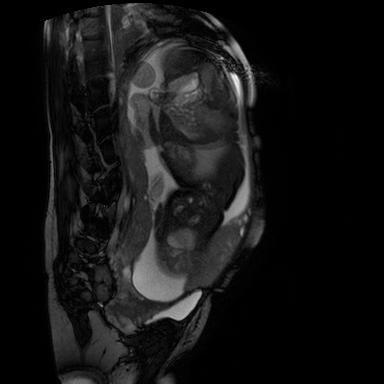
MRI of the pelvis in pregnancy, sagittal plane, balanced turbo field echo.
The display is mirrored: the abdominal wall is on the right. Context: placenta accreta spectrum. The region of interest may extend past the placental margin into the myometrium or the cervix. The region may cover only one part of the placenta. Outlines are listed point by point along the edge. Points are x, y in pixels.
Position of the placental region of interest: outline 237,221 215,233 207,245 203,261 192,273 184,294 176,300 209,284 218,274 242,237.
The region takes up about 1% of the picture's area. From top to bottom the region covers roughly 20% of the picture.